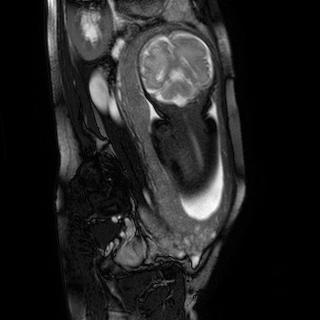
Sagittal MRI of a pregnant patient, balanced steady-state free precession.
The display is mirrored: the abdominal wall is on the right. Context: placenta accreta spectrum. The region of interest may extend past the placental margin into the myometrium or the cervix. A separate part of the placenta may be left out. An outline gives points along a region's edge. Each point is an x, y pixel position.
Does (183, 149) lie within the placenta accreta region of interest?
No, it is outside.
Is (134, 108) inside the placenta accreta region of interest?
Yes.
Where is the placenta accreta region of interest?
Placenta accreta region of interest: outline 172,22 155,23 141,29 125,46 118,71 122,112 146,171 155,206 160,219 166,225 166,231 184,256 205,249 218,236 224,215 222,210 200,224 188,218 148,141 147,108 136,84 134,57 145,39 168,28.